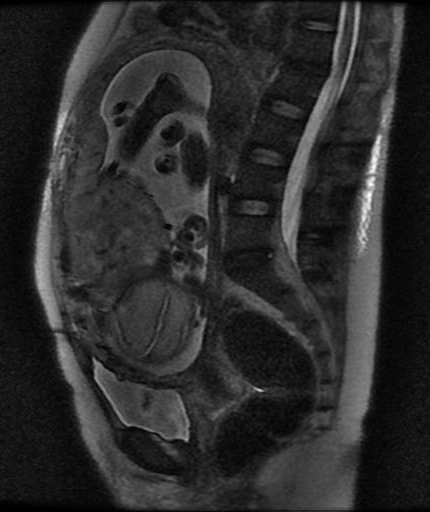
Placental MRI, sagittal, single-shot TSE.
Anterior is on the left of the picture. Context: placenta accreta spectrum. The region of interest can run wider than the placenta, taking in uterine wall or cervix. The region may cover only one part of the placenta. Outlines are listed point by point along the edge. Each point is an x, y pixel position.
From top to bottom the placental region of interest covers roughly 45% of the picture. It takes up about 8% of the picture's area.
Position of the placental region of interest: outline (65, 172) (131, 177) (155, 201) (166, 231) (166, 257) (159, 268) (121, 288) (108, 307) (105, 324) (96, 330) (111, 353) (142, 371) (174, 376) (194, 369) (205, 354) (220, 347) (243, 389) (230, 407) (212, 410) (196, 404) (183, 388) (149, 385) (122, 376) (104, 365) (73, 331) (68, 307) (57, 288) (55, 262) (53, 207) (57, 182).